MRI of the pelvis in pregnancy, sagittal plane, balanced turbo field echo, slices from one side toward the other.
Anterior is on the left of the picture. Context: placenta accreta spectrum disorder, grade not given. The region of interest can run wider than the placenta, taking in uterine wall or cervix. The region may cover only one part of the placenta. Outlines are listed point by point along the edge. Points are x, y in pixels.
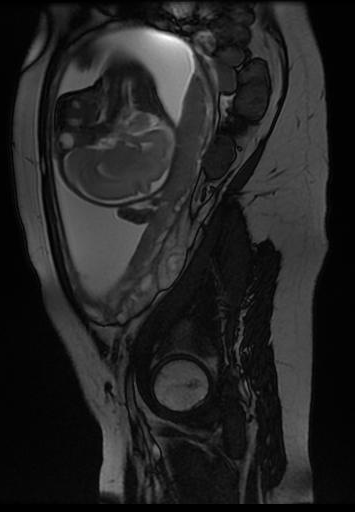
Image 1: region of interest for placenta accreta, outline (197, 75) (210, 93) (214, 117) (189, 201) (155, 259) (150, 298) (125, 321) (113, 321) (107, 305) (124, 284) (164, 197) (184, 99).
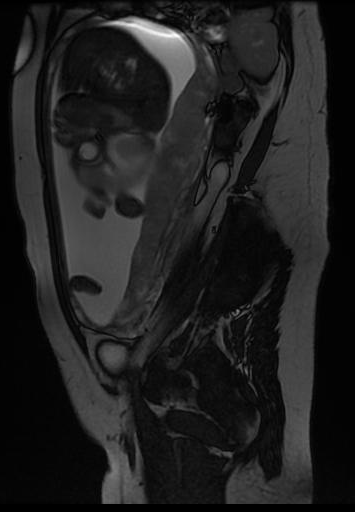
Image 2: region of interest, outline (205, 74) (218, 83) (218, 94) (205, 108) (204, 115) (211, 115) (210, 142) (176, 257) (147, 328) (139, 336) (113, 335) (103, 330) (126, 293) (163, 135) (175, 116) (180, 94) (189, 81).
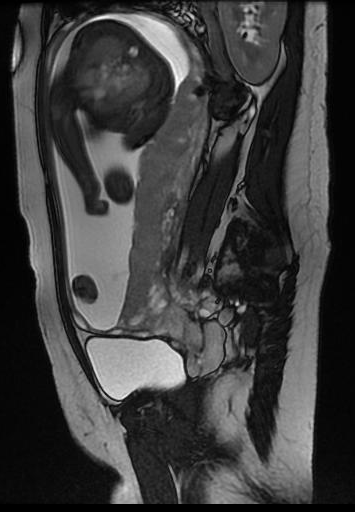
Image 3: region of interest, outline (191, 77) (202, 79) (193, 94) (205, 95) (209, 123) (191, 179) (175, 255) (172, 304) (163, 323) (149, 335) (114, 336) (110, 331) (122, 312) (132, 274) (129, 255) (142, 154) (162, 129) (178, 88).
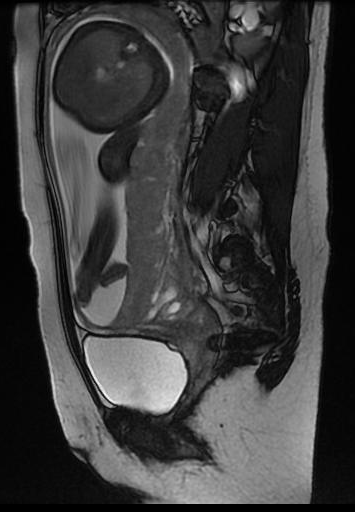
Image 4: region of interest, outline (181, 80) (190, 80) (192, 128) (181, 173) (180, 208) (188, 252) (208, 279) (206, 295) (197, 301) (211, 308) (221, 322) (220, 333) (205, 338) (206, 353) (190, 358) (169, 342) (107, 334) (128, 293) (127, 178) (133, 152) (161, 101).
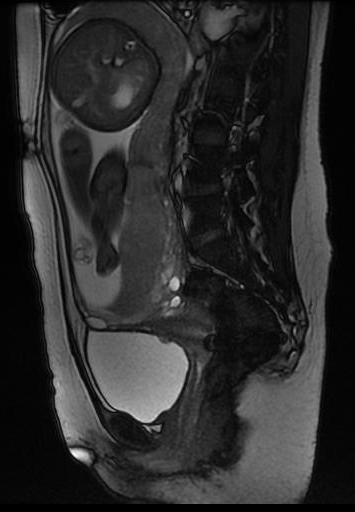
Image 5: region of interest, outline (173, 62) (183, 66) (171, 124) (169, 189) (186, 250) (182, 292) (207, 311) (213, 325) (201, 350) (147, 330) (109, 330) (108, 324) (123, 273) (130, 146).
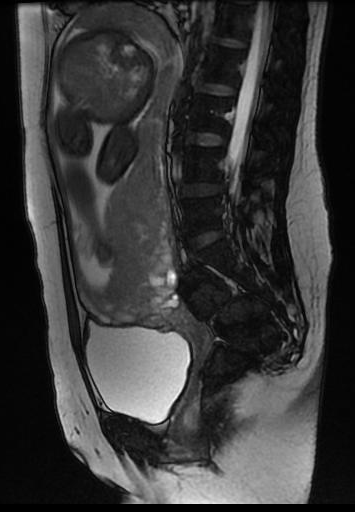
Image 6: region of interest, outline (168, 105) (164, 159) (178, 256) (177, 304) (159, 325) (108, 326) (91, 318) (82, 303) (106, 292) (113, 271) (108, 207) (136, 165) (138, 125).
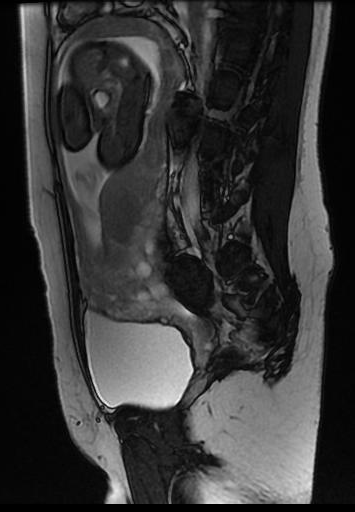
Image 7: region of interest, outline (103, 16) (160, 26) (183, 58) (185, 87) (174, 93) (164, 116) (165, 215) (155, 250) (157, 268) (170, 293) (167, 308) (153, 320) (121, 320) (89, 308) (77, 272) (71, 203) (87, 239) (103, 254) (103, 186) (140, 155) (163, 84) (161, 54) (152, 36) (125, 33) (75, 40) (83, 24).
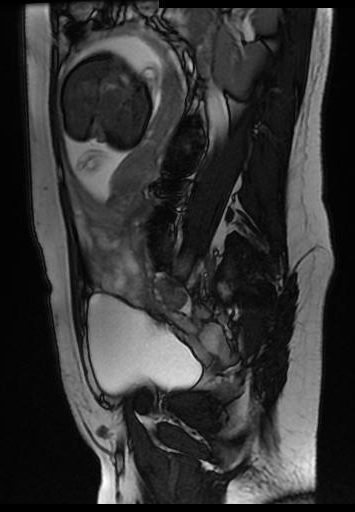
Image 8: region of interest, outline (172, 49) (184, 79) (183, 110) (169, 133) (158, 169) (144, 188) (151, 211) (131, 234) (115, 239) (103, 234) (95, 221) (98, 212) (112, 200) (119, 165) (143, 142) (154, 124) (162, 104) (163, 58).